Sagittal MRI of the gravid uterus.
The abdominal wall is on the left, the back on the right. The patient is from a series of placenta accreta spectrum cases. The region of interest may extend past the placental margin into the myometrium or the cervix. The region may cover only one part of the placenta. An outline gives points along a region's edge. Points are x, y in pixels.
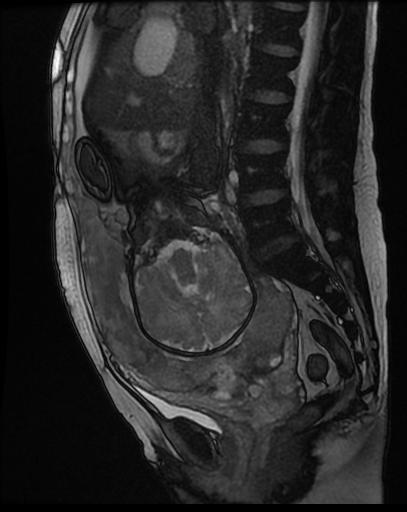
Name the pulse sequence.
Balanced steady-state free precession.
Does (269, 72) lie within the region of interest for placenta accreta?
No.
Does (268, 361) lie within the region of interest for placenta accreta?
Yes.
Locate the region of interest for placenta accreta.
Region of interest for placenta accreta: outline 69,191 93,200 98,226 125,249 123,300 137,327 160,351 178,359 205,358 236,344 253,323 260,298 220,197 234,211 252,260 290,293 298,345 298,401 292,411 268,427 251,429 216,412 173,403 123,377 94,321.